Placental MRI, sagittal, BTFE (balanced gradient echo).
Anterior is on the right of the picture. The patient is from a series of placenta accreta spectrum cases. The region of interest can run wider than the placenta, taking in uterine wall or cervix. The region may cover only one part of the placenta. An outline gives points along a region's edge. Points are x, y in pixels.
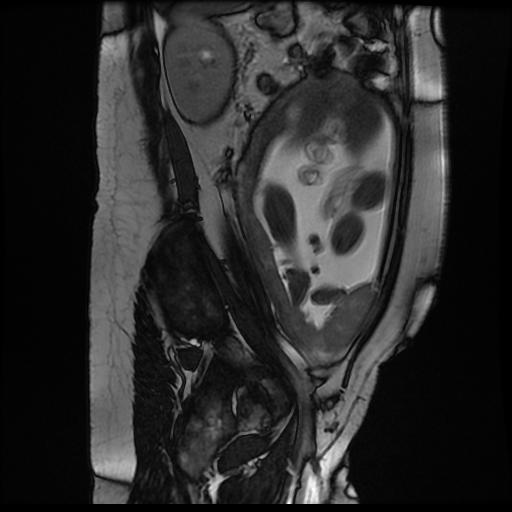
{"placenta accreta region of interest": "outline 235,195 250,255 265,285 273,318 284,336 311,365 325,365 339,360 363,327 376,295 371,284 352,291 343,298 325,326 318,330 288,302 276,277 273,255 264,235 242,198"}
The region takes up about 2% of the picture's area. From top to bottom the region covers roughly 35% of the picture.